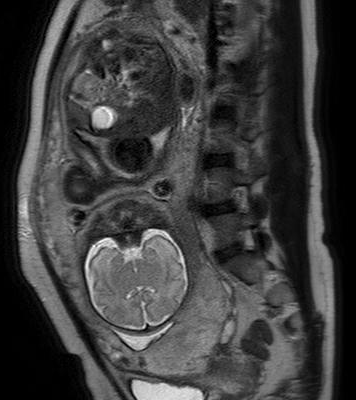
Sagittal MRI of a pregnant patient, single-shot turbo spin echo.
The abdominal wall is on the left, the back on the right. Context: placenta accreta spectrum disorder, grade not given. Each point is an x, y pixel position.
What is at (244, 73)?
Maternal vertebral body.
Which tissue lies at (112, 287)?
Fetal brain.